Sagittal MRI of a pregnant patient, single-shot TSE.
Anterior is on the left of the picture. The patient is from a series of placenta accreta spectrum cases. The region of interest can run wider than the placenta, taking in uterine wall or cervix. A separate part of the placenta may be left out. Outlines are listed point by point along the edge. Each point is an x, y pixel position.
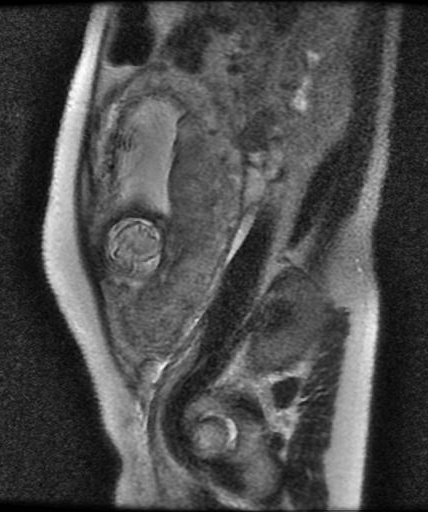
The placental region of interest fills about 7% of the picture. At its thickest the region measures about 25% of its long extent.
Placental region of interest: outline (208, 99) (231, 132) (240, 167) (236, 227) (169, 355) (139, 367) (124, 361) (105, 325) (99, 280) (139, 291) (174, 257) (179, 219) (171, 186) (181, 128) (190, 108).